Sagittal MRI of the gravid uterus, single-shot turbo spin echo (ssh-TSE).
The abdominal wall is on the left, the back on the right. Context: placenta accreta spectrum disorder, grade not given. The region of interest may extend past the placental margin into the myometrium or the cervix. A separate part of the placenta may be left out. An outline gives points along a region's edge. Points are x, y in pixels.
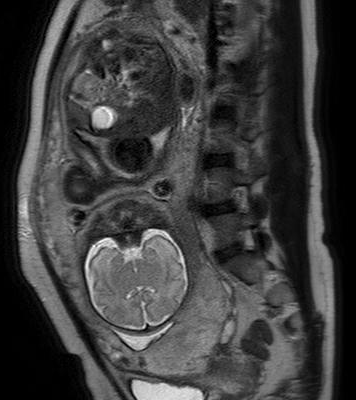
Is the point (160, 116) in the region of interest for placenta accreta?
No, it lies outside the region.
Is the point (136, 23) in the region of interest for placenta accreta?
No, it lies outside the region.
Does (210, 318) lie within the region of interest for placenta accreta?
Yes.
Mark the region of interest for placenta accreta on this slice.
Region of interest for placenta accreta: outline 197,115 201,130 193,174 193,215 203,249 215,271 232,286 235,300 236,321 232,337 220,350 227,354 259,357 257,393 239,398 208,387 146,376 115,366 71,305 43,250 36,223 36,180 51,158 56,189 66,223 71,228 73,252 95,317 132,351 139,352 157,341 191,301 197,278 172,213 173,182 168,173.